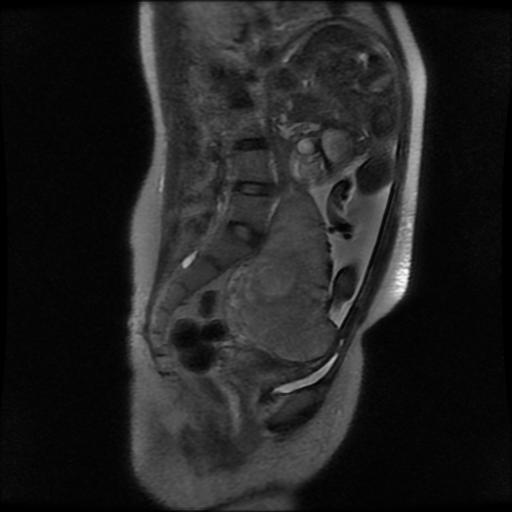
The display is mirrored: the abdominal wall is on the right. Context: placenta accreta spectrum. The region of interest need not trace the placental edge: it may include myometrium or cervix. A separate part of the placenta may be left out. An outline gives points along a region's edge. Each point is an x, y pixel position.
MRI of the pelvis in pregnancy, sagittal plane, single-shot fast spin echo.
Position of the placental region of interest: outline 278,166 282,191 274,215 248,262 232,272 226,296 224,317 243,351 222,348 213,364 221,385 235,392 321,367 338,338 325,301 330,260 322,220 313,200.
Measurements: From top to bottom the region covers roughly 45% of the picture.